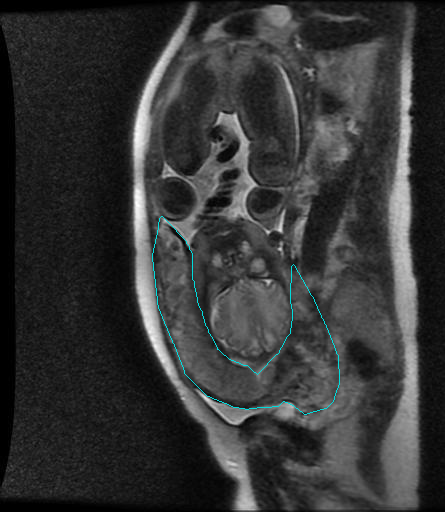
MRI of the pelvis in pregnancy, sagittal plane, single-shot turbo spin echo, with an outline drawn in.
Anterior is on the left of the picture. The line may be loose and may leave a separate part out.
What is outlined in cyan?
The placental region of interest. It fills about 6% of the picture. From top to bottom the region covers roughly 40% of the picture.